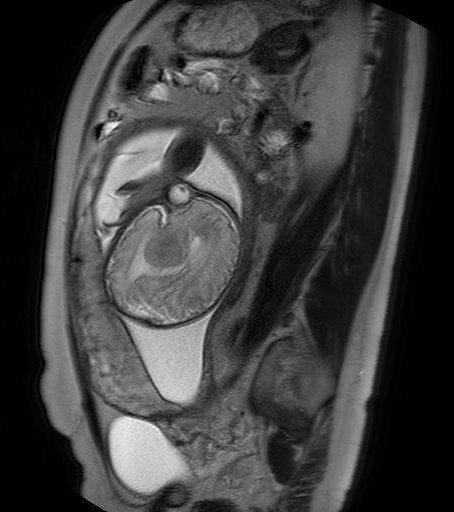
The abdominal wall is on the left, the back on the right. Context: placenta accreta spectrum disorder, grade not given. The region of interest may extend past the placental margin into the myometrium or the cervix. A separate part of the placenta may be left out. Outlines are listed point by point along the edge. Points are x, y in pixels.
MRI of the pelvis in pregnancy, sagittal plane, single-shot TSE, slices from one side toward the other.
Image 1: placenta accreta region of interest, outline 90,205 98,243 100,297 123,326 152,386 167,403 182,407 172,417 130,414 104,402 82,381 69,306 70,256 77,216.
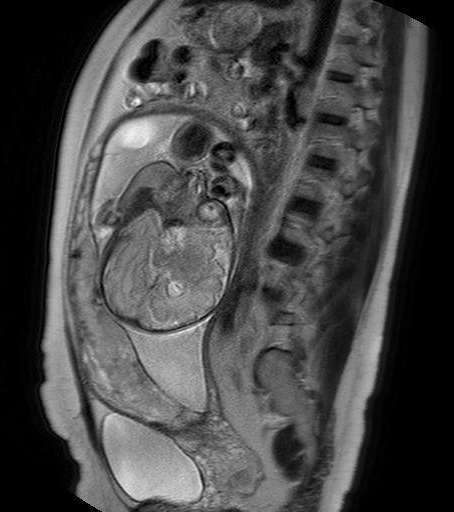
Image 2: region of interest, outline 86,209 93,233 96,288 105,309 127,334 141,368 160,392 203,414 205,418 191,431 169,434 120,414 95,394 85,378 69,290 69,257.
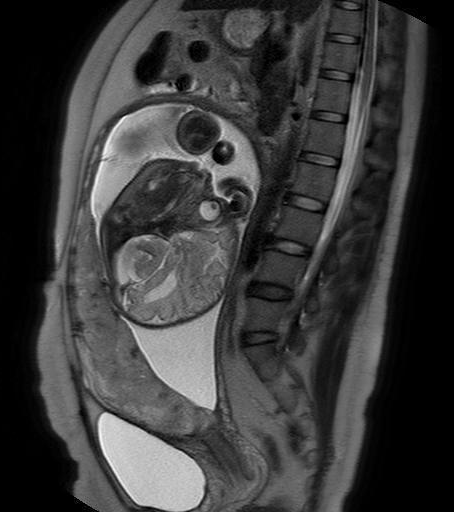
Image 3: region of interest, outline 88,209 109,305 148,371 200,410 223,405 237,433 260,453 266,484 252,500 230,497 195,457 105,410 85,390 68,263 75,222.
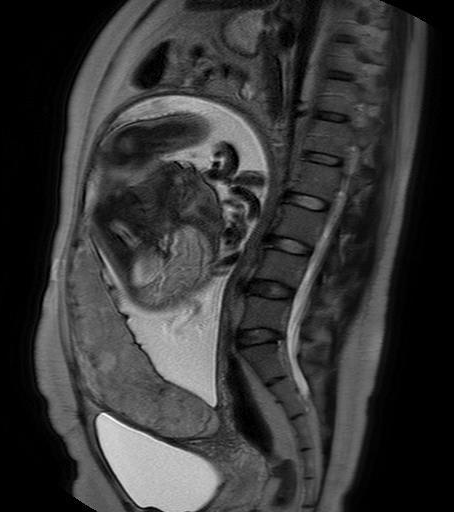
Image 4: region of interest, outline 80,225 101,261 107,293 154,373 213,408 217,434 179,441 150,435 101,410 84,392 67,307 67,271.
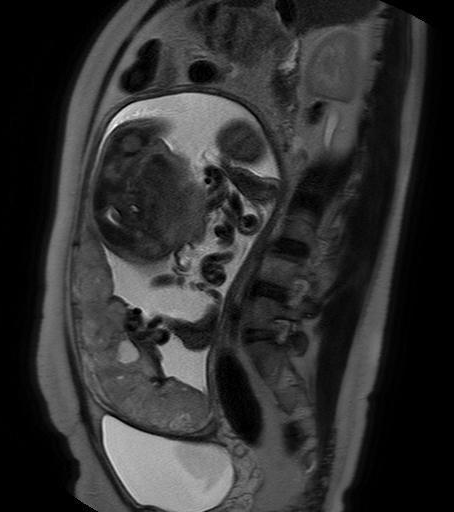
Image 5: region of interest, outline 83,210 110,269 109,299 126,305 122,317 126,334 149,354 157,379 211,394 218,425 210,434 173,437 136,427 101,407 87,388 73,338 71,295 73,248.
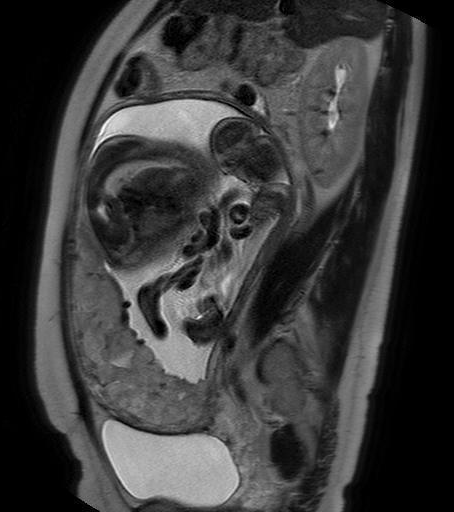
Image 6: region of interest, outline 83,221 123,297 135,338 161,373 191,383 213,378 207,423 189,432 141,428 106,410 82,380 72,346 67,249 71,230.
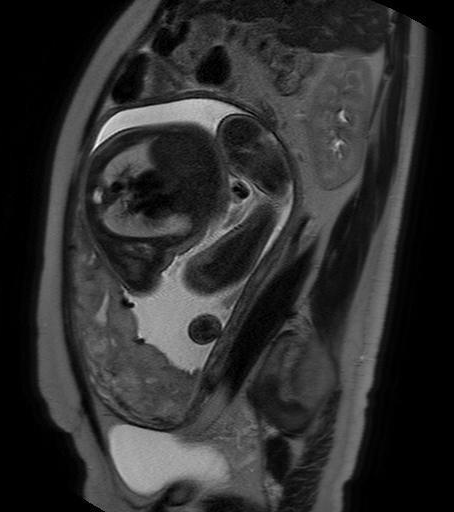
Image 7: region of interest, outline 78,213 130,311 137,339 177,370 204,370 189,414 164,432 121,418 91,391 78,363 68,281 68,237.
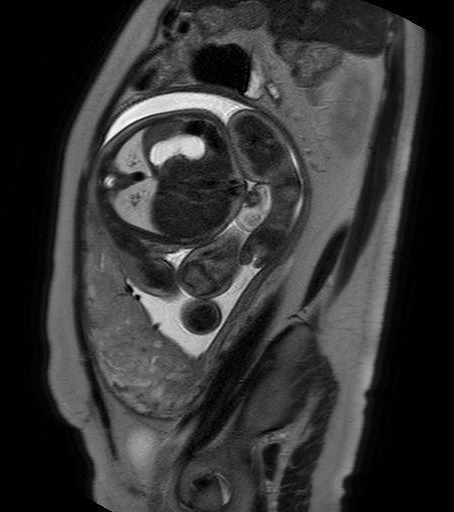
Image 8: region of interest, outline 91,210 127,296 148,321 189,361 213,347 212,368 190,406 143,416 103,379 81,296 81,214.
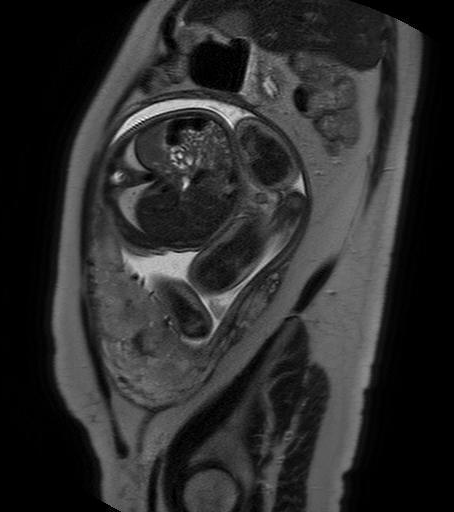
Image 9: region of interest, outline 99,208 122,275 147,291 176,338 202,347 231,317 228,342 196,392 177,405 155,409 132,401 110,379 95,345 85,231.
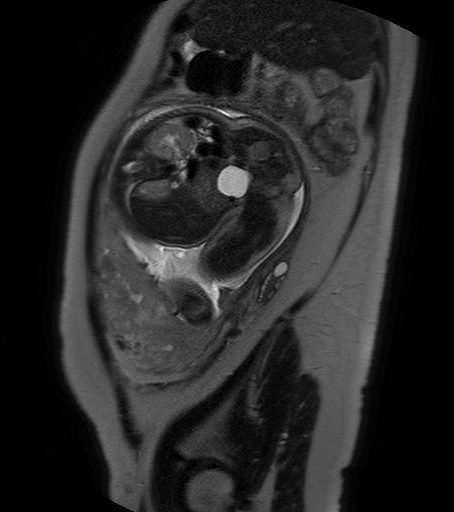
Image 10: region of interest, outline 105,198 166,311 187,324 221,315 223,332 211,360 182,380 138,385 113,362 97,315 93,271 93,222.
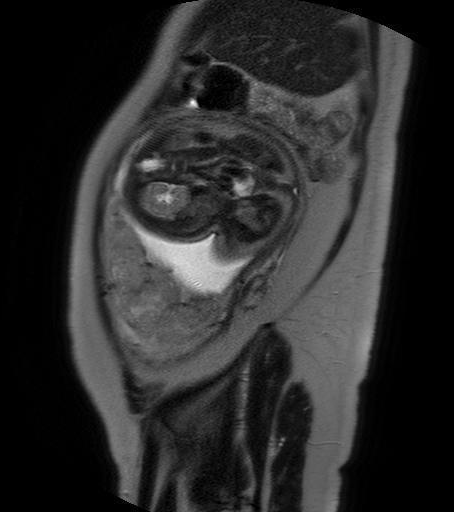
Image 11: region of interest, outline 114,194 148,263 167,267 174,277 174,300 211,299 237,280 228,319 195,351 162,363 139,356 117,324 101,279 101,219.
The region is largest on image 3.